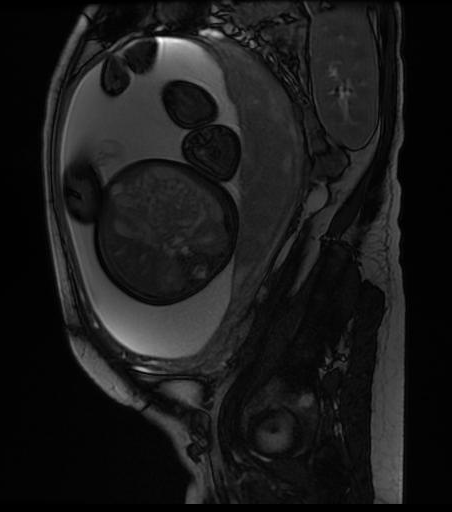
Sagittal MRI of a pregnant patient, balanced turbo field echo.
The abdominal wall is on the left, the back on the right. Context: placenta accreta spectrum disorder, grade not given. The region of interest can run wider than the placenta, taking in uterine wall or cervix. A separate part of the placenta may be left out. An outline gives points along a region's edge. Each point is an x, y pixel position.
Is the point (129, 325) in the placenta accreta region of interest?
No, it is outside.
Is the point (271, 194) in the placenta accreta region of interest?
Yes, it is inside.
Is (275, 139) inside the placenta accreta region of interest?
Yes, it lies within the region.
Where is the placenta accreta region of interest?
Placenta accreta region of interest: outline 210,42 231,42 257,52 260,62 274,73 300,107 300,128 311,171 298,212 256,296 247,336 227,370 207,379 166,373 162,365 194,359 219,330 231,309 236,249 244,223 243,120 230,96 221,57.